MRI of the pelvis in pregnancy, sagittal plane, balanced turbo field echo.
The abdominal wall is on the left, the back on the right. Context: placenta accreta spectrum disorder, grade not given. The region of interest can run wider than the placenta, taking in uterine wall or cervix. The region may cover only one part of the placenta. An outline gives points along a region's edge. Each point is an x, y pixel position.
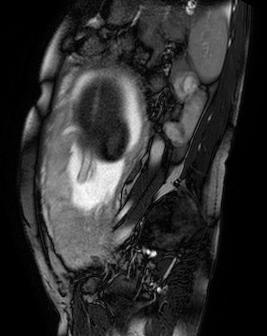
Region of interest for placenta accreta: outline 64,100 68,100 65,123 70,131 65,163 69,205 80,214 102,205 112,206 109,252 101,261 78,268 60,262 44,228 41,208 41,155 49,113.
- The region takes up about 7% of the picture's area.